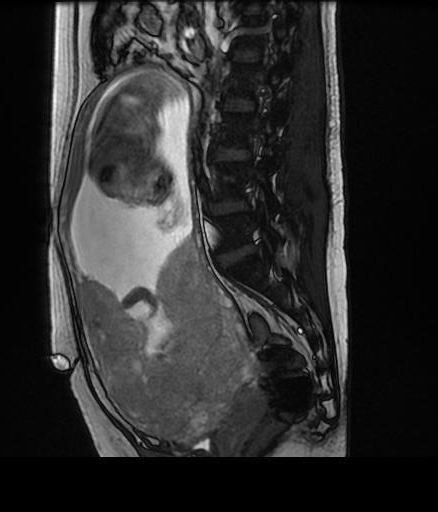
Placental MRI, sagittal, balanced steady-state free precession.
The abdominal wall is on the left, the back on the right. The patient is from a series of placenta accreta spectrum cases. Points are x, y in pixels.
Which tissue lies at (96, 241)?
Amniotic fluid.
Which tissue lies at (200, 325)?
Placenta.
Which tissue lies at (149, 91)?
Fetal trunk.
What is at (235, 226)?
Maternal vertebral body.
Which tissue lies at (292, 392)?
Rectum or sigmoid colon.